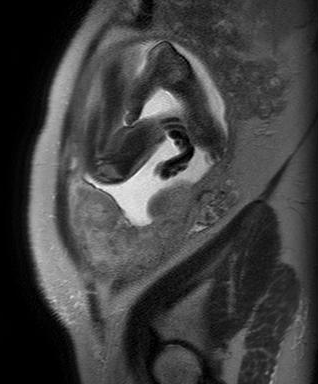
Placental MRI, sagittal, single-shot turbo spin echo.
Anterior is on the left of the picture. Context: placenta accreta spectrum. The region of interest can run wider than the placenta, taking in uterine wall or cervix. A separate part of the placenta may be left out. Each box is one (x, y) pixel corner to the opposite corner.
- The region of interest for placenta accreta takes up about 7% of the picture's area.
Position of the region of interest for placenta accreta: box (65, 178) to (199, 282).